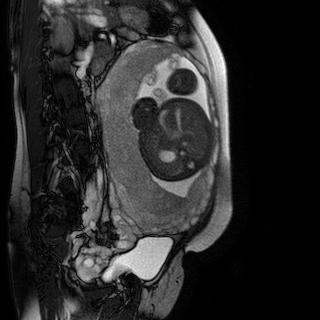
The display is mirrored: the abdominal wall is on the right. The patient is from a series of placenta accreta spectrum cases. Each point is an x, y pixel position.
Placental MRI, sagittal, balanced SSFP.
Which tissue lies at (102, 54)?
Maternal bowel.
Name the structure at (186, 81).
Fetal limb.
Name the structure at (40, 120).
Paraspinal muscle.
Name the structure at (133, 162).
Placenta.
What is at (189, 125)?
Fetal trunk.